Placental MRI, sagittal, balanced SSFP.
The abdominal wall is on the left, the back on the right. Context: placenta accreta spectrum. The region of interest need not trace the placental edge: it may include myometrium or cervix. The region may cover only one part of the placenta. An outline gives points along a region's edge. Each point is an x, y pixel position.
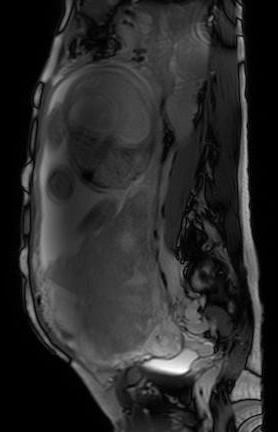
Placenta accreta region of interest: outline 157,179 157,260 171,319 183,333 182,347 170,358 152,357 125,369 84,366 47,327 36,261 47,268 60,256 74,256 86,237 97,236 117,215 135,185.
The region is at most about 60% as thick as it is long. It fills about 14% of the picture.